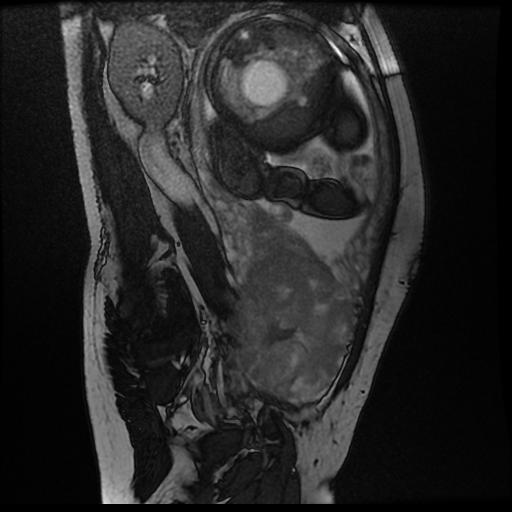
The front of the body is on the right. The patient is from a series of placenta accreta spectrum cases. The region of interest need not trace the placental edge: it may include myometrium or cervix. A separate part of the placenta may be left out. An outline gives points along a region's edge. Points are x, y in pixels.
MRI of the pelvis in pregnancy, sagittal plane.
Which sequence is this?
Balanced steady-state free precession.
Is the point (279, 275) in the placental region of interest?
Yes, it lies within the region.
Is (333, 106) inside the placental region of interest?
No, it lies outside the region.
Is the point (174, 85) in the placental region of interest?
No, it is outside.
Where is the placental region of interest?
Placental region of interest: outline 252,204 213,206 242,294 227,315 235,354 250,384 297,409 325,394 344,361 356,333 353,286 296,231.